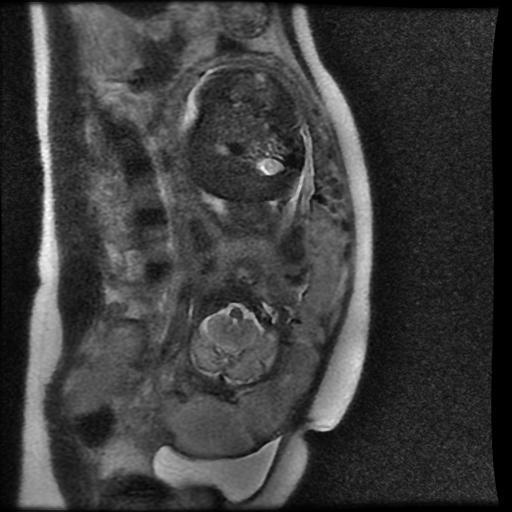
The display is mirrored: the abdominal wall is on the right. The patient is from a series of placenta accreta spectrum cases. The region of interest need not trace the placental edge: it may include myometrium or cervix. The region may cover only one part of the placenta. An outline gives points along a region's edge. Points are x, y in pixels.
MRI of the pelvis in pregnancy, sagittal plane, single-shot fast spin echo.
Placenta accreta region of interest: outline 327,195 318,195 312,204 313,281 297,322 295,350 285,374 237,402 214,403 192,392 167,369 157,372 152,387 164,437 177,452 210,459 245,455 286,425 314,382 351,273 350,227.
The region fills about 6% of the picture.